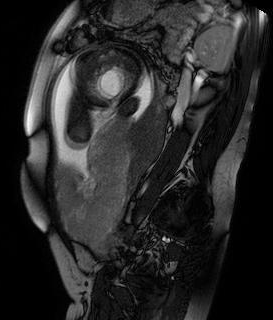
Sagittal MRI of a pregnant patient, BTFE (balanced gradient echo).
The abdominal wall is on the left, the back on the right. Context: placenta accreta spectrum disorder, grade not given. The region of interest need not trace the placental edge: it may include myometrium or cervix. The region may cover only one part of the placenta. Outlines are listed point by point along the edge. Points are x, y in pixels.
At its thickest the placental region of interest measures about 35% of its long extent.
{"placental region of interest": "outline 158,98 166,121 161,148 132,191 107,245 107,254 99,258 85,244 71,238 63,225 56,198 56,164 79,172 78,188 90,198 96,185 89,171 88,151 95,134 112,120 136,121"}